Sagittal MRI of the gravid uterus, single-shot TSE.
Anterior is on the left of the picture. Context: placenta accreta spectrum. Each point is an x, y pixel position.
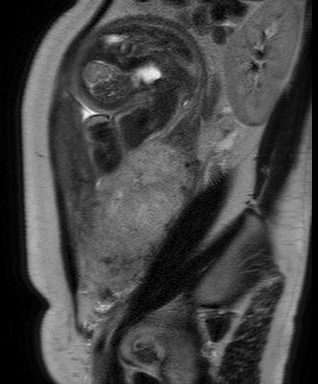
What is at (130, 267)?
Placenta.
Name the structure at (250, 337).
Gluteal muscle.
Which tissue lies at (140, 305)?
Iliopsoas muscle.
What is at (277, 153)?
Paraspinal muscle.
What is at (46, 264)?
Subcutaneous fat.